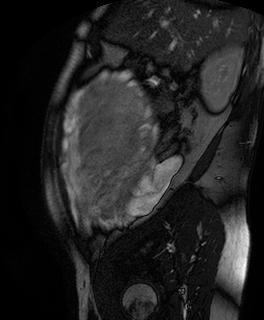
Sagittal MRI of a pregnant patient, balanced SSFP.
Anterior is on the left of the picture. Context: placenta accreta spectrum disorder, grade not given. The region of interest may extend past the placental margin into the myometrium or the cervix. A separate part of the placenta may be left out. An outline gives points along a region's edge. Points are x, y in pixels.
Position of the placenta accreta region of interest: outline 104,70 107,74 131,72 144,88 159,138 152,161 133,187 124,223 109,229 93,221 86,235 75,228 68,205 62,167 63,116 71,97.
The region takes up about 14% of the picture's area. It is at most about 55% as thick as it is long.